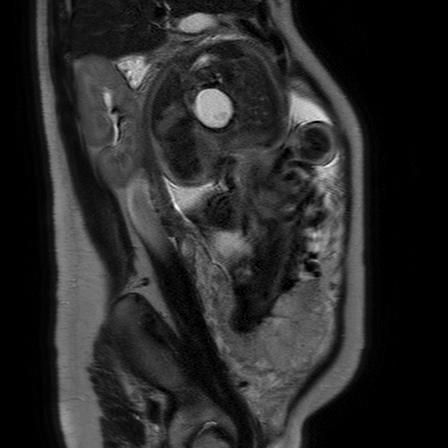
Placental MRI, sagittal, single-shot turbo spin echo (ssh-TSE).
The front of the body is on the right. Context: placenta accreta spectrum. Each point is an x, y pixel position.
Position of the fetal trunk: (213, 108) and (185, 164).
Position of the maternal kidney: (117, 169).
Position of the iliopsoas muscle: (172, 273) and (189, 348).
Position of the placenta: (304, 347) and (259, 350).
Position of the gluteal muscle: (121, 419).